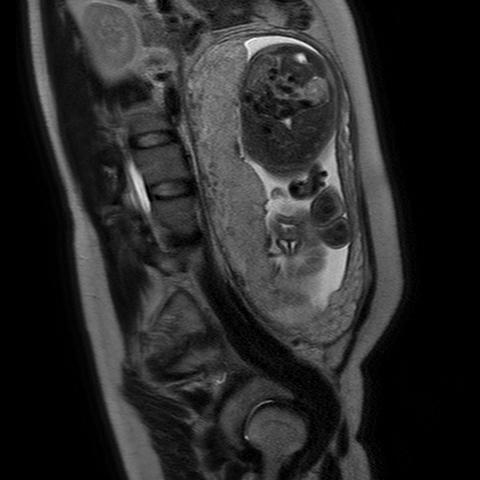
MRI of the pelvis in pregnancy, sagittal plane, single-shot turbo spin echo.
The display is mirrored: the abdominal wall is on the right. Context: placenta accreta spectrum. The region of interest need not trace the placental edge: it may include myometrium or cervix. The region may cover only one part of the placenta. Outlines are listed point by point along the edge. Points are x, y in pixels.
Position of the placenta accreta region of interest: outline 227,34 197,59 186,87 186,110 203,200 220,248 253,308 282,335 318,344 315,310 307,306 294,311 281,305 270,291 263,234 265,191 256,173 238,157 233,142 236,89 245,68 245,52 241,42.
At its thickest the region measures about 20% of its long extent. It takes up about 6% of the picture's area.